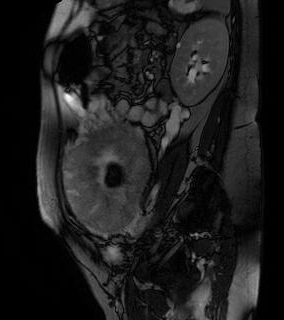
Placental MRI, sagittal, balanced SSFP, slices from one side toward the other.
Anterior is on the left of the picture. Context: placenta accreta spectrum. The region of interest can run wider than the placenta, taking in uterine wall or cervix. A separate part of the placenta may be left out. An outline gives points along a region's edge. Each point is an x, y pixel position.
Image 1: placenta accreta region of interest, outline (130, 132) (139, 133) (144, 142) (149, 172) (129, 222) (104, 236) (86, 226) (70, 206) (64, 184) (66, 157) (70, 150) (81, 146) (103, 147) (95, 159) (96, 179) (104, 189) (117, 191) (127, 183) (126, 165) (117, 154) (117, 143).
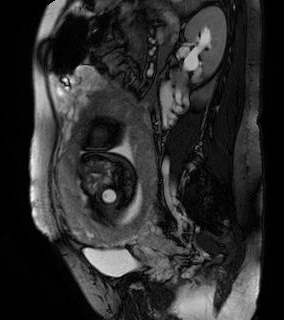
Image 2: region of interest, outline (101, 89) (124, 91) (149, 118) (155, 166) (156, 222) (172, 247) (162, 258) (141, 259) (125, 246) (101, 248) (85, 244) (73, 239) (66, 223) (55, 174) (60, 158) (67, 150) (75, 147) (79, 148) (75, 169) (79, 196) (97, 224) (105, 227) (124, 226) (140, 210) (142, 190) (129, 136) (129, 123) (113, 114) (93, 113) (88, 104) (90, 91).
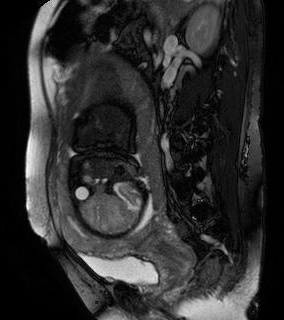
Image 3: region of interest, outline (114, 57) (130, 64) (148, 84) (157, 124) (166, 218) (179, 239) (195, 251) (191, 267) (174, 277) (135, 255) (104, 258) (83, 253) (62, 236) (55, 180) (63, 154) (70, 206) (80, 225) (90, 233) (125, 240) (140, 233) (151, 216) (152, 188) (137, 148) (137, 110) (104, 58).
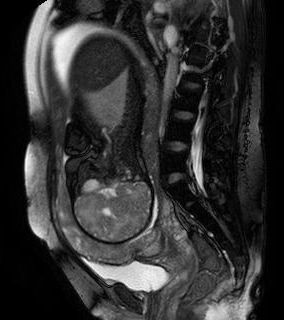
Image 4: region of interest, outline (146, 64) (151, 69) (159, 89) (160, 105) (156, 129) (159, 185) (173, 202) (175, 214) (194, 254) (193, 263) (189, 268) (182, 270) (138, 258) (131, 259) (124, 264) (111, 261) (89, 261) (69, 244) (62, 232) (56, 212) (56, 180) (60, 164) (68, 208) (79, 230) (93, 241) (105, 247) (116, 248) (146, 236) (156, 223) (158, 197) (143, 155).
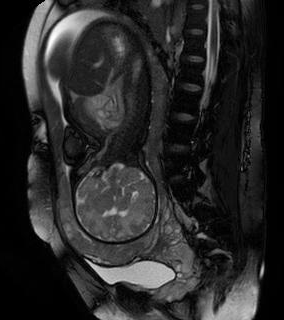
Image 5: region of interest, outline (149, 49) (160, 63) (167, 85) (160, 118) (160, 155) (170, 200) (193, 251) (190, 266) (184, 270) (147, 257) (130, 263) (99, 265) (70, 243) (63, 231) (59, 214) (60, 169) (64, 175) (71, 218) (81, 232) (92, 240) (109, 246) (131, 244) (144, 237) (159, 220) (161, 198) (157, 178) (146, 154) (153, 99) (153, 62).
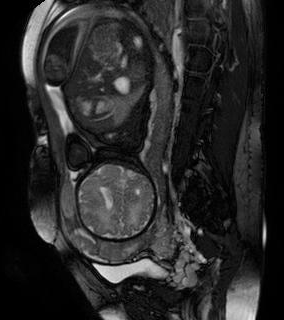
Image 6: region of interest, outline (156, 52) (172, 95) (170, 135) (160, 169) (171, 191) (173, 228) (181, 252) (169, 269) (148, 256) (122, 264) (95, 262) (67, 239) (60, 205) (63, 184) (67, 173) (78, 227) (93, 238) (120, 243) (135, 240) (150, 230) (158, 209) (158, 188) (145, 154) (151, 144) (150, 131) (158, 105) (153, 74).
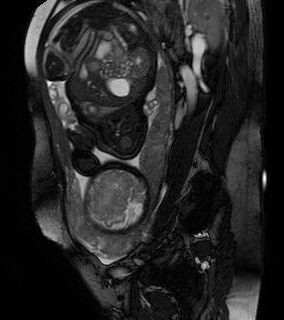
Image 7: region of interest, outline (167, 61) (173, 73) (175, 112) (170, 149) (158, 195) (144, 236) (138, 245) (120, 258) (104, 263) (80, 243) (71, 231) (67, 216) (67, 196) (71, 180) (72, 177) (79, 190) (83, 218) (99, 232) (123, 235) (135, 231) (143, 223) (150, 208) (150, 184) (140, 159) (157, 114) (158, 69).
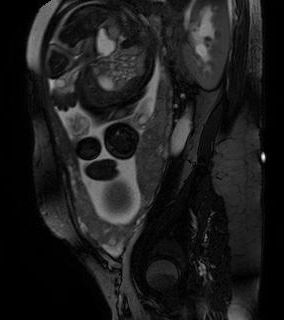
Image 8: region of interest, outline (163, 70) (168, 73) (171, 86) (171, 117) (164, 172) (157, 194) (128, 236) (123, 251) (114, 257) (91, 242) (79, 227) (72, 199) (70, 172) (76, 161) (92, 207) (104, 222) (114, 226) (128, 225) (135, 218) (140, 205) (136, 155) (145, 126) (155, 108).
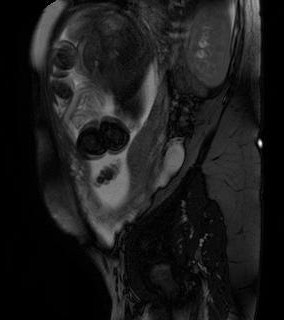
Image 9: region of interest, outline (168, 116) (160, 167) (151, 195) (147, 202) (128, 218) (109, 240) (93, 228) (81, 205) (69, 156) (86, 164) (88, 182) (93, 197) (99, 205) (105, 211) (117, 211) (123, 203) (130, 185) (128, 165) (130, 145) (149, 121).
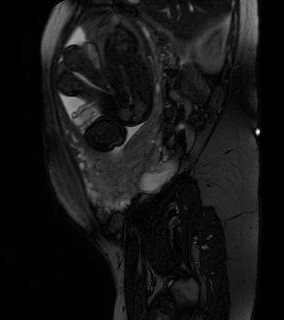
Image 10: region of interest, outline (160, 92) (154, 163) (139, 176) (128, 203) (118, 210) (98, 207) (89, 197) (73, 151) (75, 135) (103, 155) (117, 153) (149, 118).